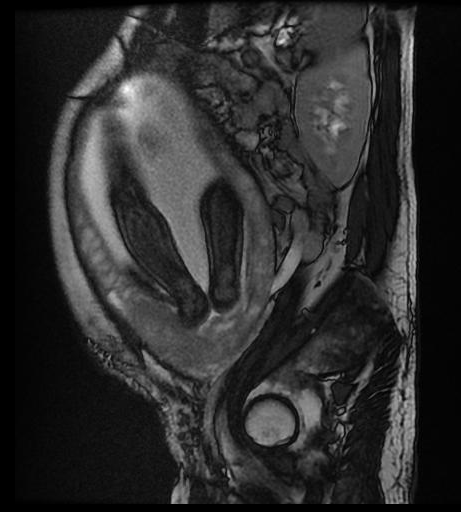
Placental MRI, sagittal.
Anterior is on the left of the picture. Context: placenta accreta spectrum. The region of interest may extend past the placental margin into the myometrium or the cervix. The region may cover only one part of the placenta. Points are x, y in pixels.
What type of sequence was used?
Balanced steady-state free precession.
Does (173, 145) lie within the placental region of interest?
No, it lies outside the region.
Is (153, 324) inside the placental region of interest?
Yes.
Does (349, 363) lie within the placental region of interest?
No, it lies outside the region.